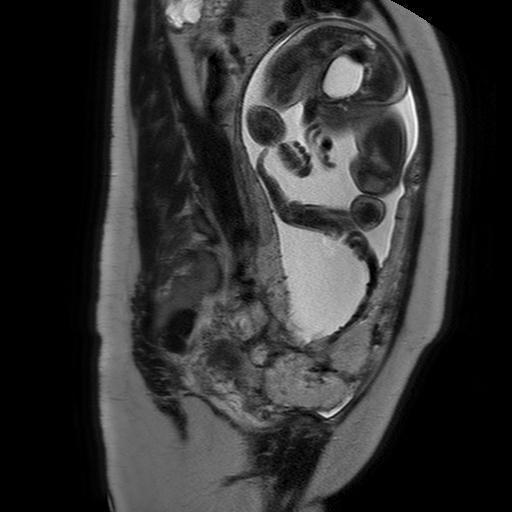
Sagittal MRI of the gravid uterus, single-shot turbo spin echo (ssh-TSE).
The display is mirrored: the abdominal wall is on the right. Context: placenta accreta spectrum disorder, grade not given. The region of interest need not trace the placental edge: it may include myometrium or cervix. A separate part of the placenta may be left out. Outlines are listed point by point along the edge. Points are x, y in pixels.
Position of the region of interest for placenta accreta: outline 238,142 243,170 243,234 238,260 194,360 199,384 220,391 249,411 327,409 342,404 367,372 391,318 400,287 410,198 400,202 368,309 334,335 313,345 296,346 290,338 275,219.
- The region takes up about 9% of the picture's area.
- From top to bottom the region covers roughly 55% of the picture.